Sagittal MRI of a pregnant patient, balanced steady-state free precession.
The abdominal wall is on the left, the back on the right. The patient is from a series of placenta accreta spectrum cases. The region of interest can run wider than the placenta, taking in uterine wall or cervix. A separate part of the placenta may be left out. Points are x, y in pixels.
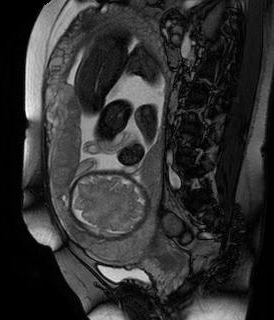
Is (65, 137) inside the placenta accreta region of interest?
Yes.
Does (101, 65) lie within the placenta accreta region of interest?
No, it is outside.
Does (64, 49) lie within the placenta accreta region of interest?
No, it is outside.